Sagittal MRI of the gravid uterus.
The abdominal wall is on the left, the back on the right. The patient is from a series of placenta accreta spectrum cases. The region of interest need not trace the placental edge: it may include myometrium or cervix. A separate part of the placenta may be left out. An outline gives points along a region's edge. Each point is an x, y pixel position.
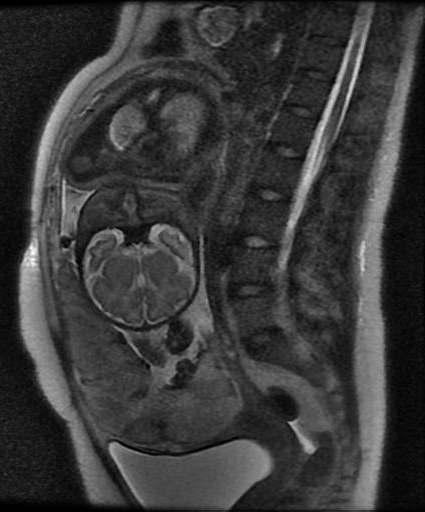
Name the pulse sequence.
Single-shot fast spin echo.
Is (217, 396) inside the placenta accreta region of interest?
Yes, it is inside.
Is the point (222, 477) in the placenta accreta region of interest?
No, it is outside.
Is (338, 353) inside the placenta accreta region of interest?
No, it is outside.
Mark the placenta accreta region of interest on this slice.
Placenta accreta region of interest: outline 59,252 86,306 148,364 155,390 185,385 216,335 226,336 246,381 287,425 284,437 263,446 240,436 180,453 145,452 113,439 78,389 62,342 53,276.